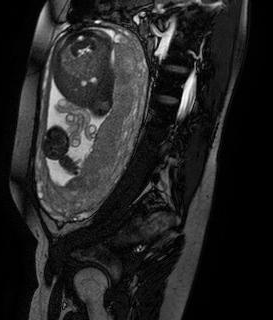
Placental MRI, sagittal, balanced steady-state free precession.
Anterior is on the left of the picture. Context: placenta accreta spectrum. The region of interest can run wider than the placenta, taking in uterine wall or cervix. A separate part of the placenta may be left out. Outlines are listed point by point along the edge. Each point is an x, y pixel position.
Position of the placenta accreta region of interest: outline 123,26 135,34 148,69 145,112 130,162 100,207 92,214 81,220 57,221 39,203 34,184 34,169 40,158 43,172 50,183 58,187 66,185 81,173 95,149 104,122 114,108 115,42.
From top to bottom the region covers roughly 60% of the picture.